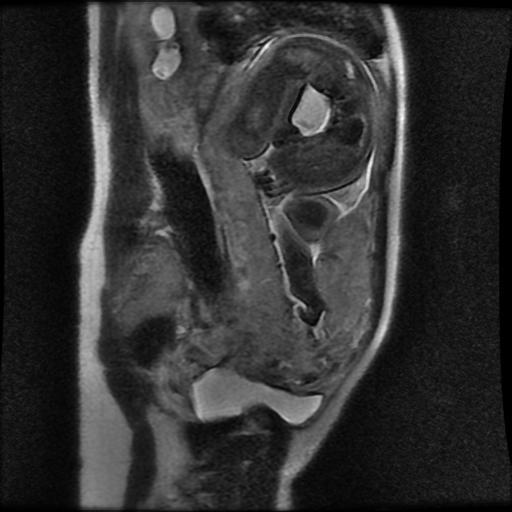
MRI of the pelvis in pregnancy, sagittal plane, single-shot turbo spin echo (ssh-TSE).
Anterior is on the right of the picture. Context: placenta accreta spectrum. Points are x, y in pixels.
{"maternal bowel": "(228, 38)", "iliopsoas muscle": "(188, 209)", "subcutaneous fat": "(111, 457)"}